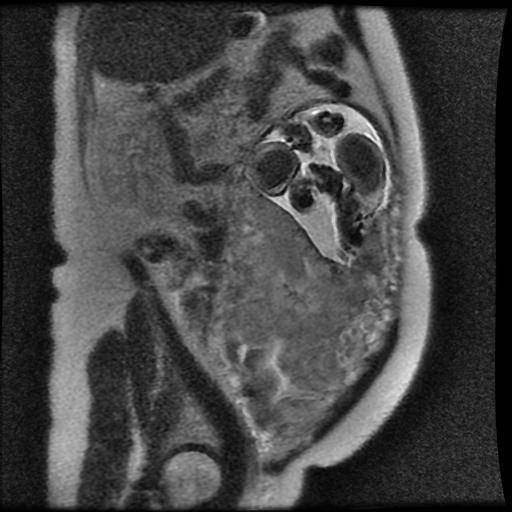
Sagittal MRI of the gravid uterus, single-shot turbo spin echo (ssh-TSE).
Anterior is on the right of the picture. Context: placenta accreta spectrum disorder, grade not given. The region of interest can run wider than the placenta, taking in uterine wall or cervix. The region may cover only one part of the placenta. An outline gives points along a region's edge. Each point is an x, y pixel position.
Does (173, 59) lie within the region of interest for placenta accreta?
No, it lies outside the region.
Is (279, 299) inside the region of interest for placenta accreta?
Yes, it is inside.
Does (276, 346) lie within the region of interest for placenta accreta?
Yes, it is inside.
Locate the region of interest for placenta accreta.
Region of interest for placenta accreta: outline (235, 179) (210, 339) (247, 417) (279, 444) (310, 435) (388, 331) (398, 288) (394, 218) (382, 214) (353, 266) (333, 264) (288, 215).